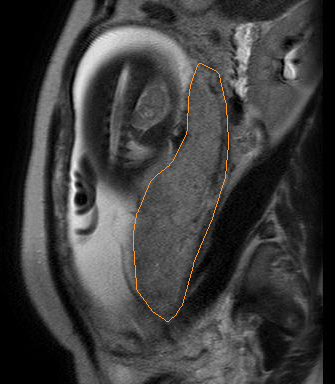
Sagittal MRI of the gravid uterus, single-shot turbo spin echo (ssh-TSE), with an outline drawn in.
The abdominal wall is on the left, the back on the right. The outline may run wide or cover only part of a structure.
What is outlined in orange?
The region of interest for placenta accreta. From top to bottom the region covers roughly 65% of the picture. At its thickest the region measures about 25% of its long extent.